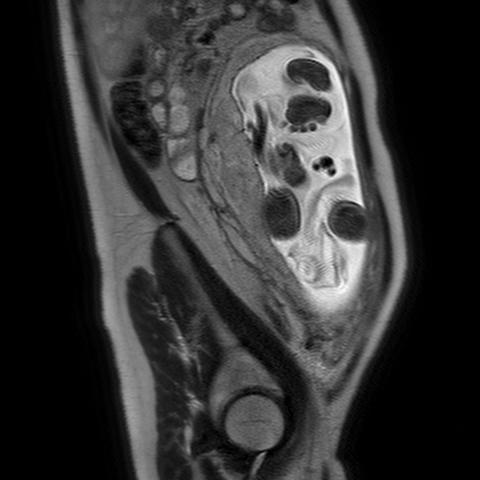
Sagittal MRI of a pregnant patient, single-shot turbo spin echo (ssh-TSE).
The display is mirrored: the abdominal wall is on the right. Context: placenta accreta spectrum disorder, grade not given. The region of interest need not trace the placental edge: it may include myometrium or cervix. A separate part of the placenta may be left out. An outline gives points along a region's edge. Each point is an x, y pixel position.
Position of the placental region of interest: outline 294,37 265,37 234,44 213,77 201,113 198,166 227,234 304,310 296,282 262,228 259,181 231,90 231,83 244,65.
The region takes up about 4% of the picture's area. It spans about 55% of the picture's height.